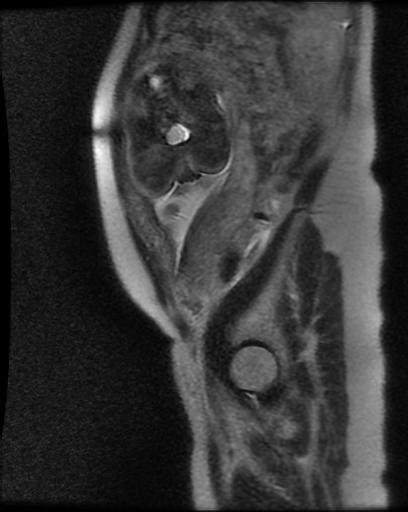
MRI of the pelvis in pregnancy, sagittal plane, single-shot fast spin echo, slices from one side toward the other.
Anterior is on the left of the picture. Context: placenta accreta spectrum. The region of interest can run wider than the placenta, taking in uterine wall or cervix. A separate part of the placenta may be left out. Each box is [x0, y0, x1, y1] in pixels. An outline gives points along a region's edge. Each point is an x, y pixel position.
Image 1: placental region of interest, outline 239,161 257,167 252,201 242,223 216,256 210,288 201,298 198,308 181,307 145,254 128,215 122,190 125,188 145,201 170,247 171,272 178,277 191,228 214,191 223,187.
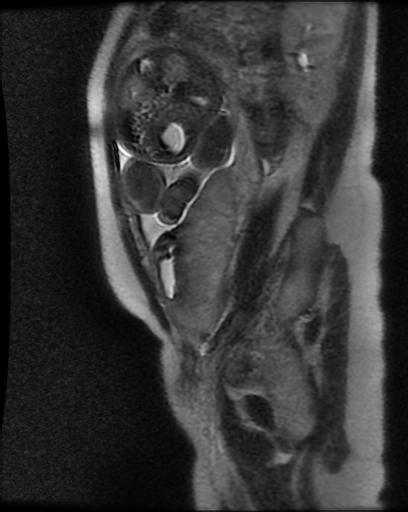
Image 2: region of interest, outline 254,156 258,156 262,183 241,243 227,307 208,334 182,333 161,310 161,301 177,299 178,244 187,217 210,177.
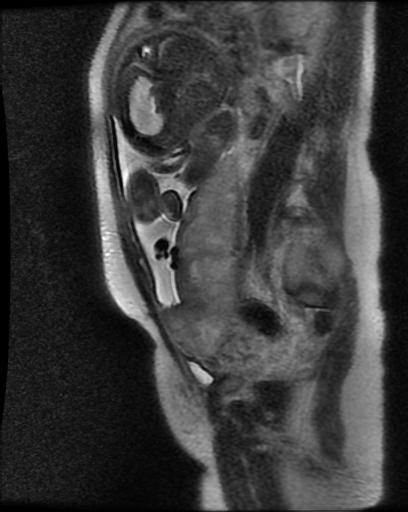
Image 3: region of interest, outline 241,146 252,147 254,158 238,319 217,361 198,363 182,354 158,315 182,301 175,258 191,200 227,152.
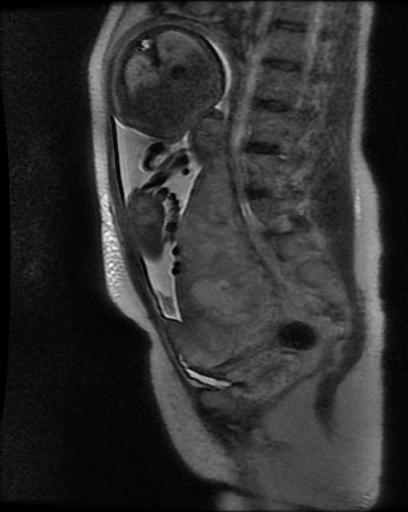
Image 4: region of interest, outline 226,147 238,213 281,310 262,352 222,370 200,371 182,360 162,318 181,320 175,260 182,225 203,169.
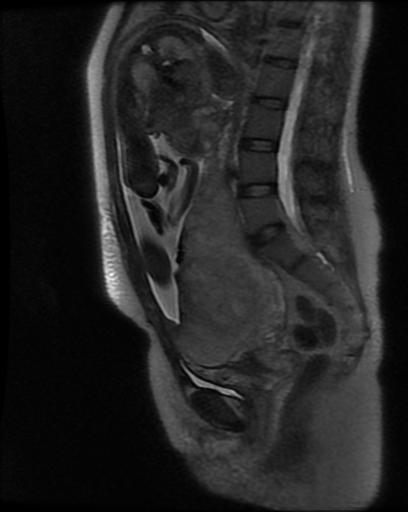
Image 5: region of interest, outline 219,146 229,146 229,183 248,250 280,282 284,313 268,348 298,354 291,377 271,393 196,374 163,328 163,320 173,326 182,320 181,234.
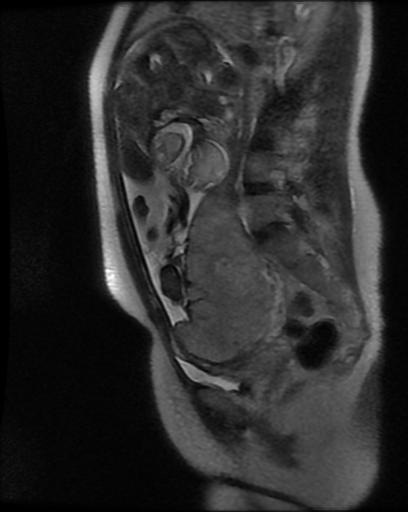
Image 6: region of interest, box [168, 177, 289, 382].
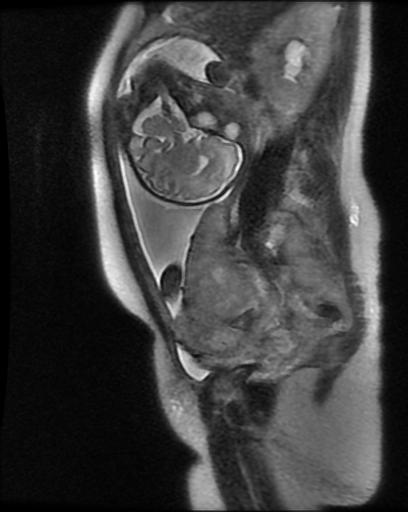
Image 7: region of interest, box [175, 197, 276, 371].
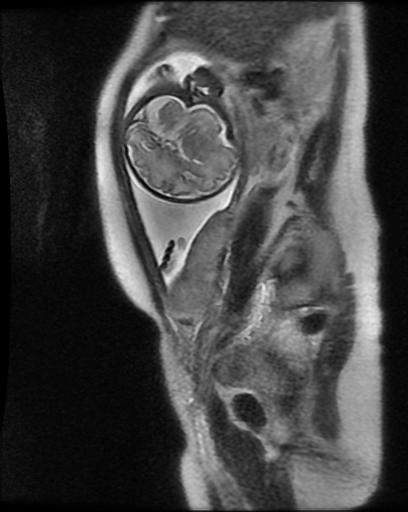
Image 8: region of interest, outline 227,208 226,246 206,316 189,324 168,315 165,301 181,278 189,251 210,218.
The region is largest on image 5.